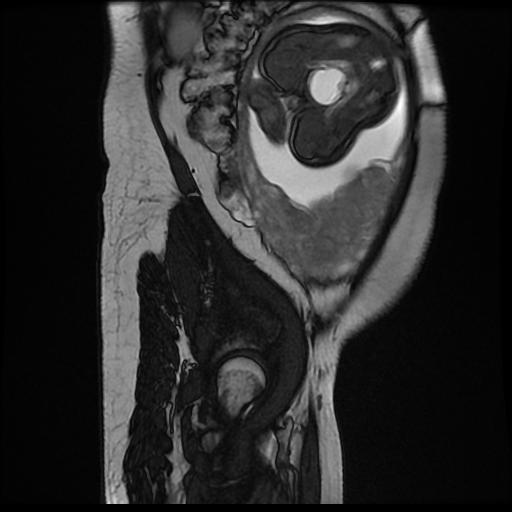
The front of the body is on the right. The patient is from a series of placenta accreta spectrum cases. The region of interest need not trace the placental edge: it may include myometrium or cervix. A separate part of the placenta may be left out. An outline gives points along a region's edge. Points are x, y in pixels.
Sagittal MRI of a pregnant patient, balanced turbo field echo.
Placenta accreta region of interest: outline (241, 136) (239, 174) (268, 249) (299, 277) (345, 271) (361, 258) (397, 183) (397, 167) (369, 167) (330, 200) (311, 202) (309, 212) (263, 180).
Measurements: The region spans about 30% of the picture's height. It takes up about 4% of the picture's area.